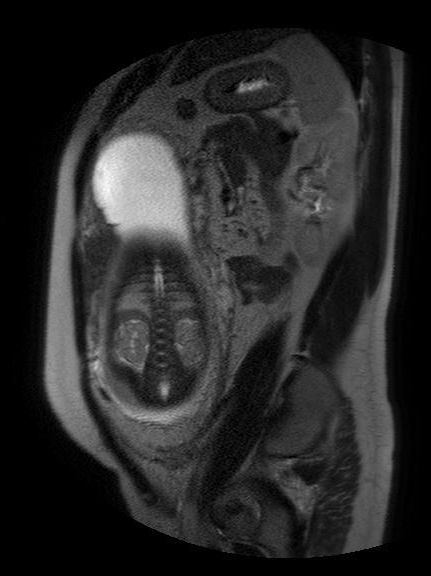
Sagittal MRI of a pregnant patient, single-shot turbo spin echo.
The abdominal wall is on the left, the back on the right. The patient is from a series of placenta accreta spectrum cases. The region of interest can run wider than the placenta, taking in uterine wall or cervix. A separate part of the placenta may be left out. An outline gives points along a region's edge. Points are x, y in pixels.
The placenta accreta region of interest takes up about 1% of the picture's area.
{"placenta accreta region of interest": "outline 91,374 102,392 125,415 165,423 187,419 213,381 216,380 216,383 209,415 184,450 161,458 151,458 127,442 97,402"}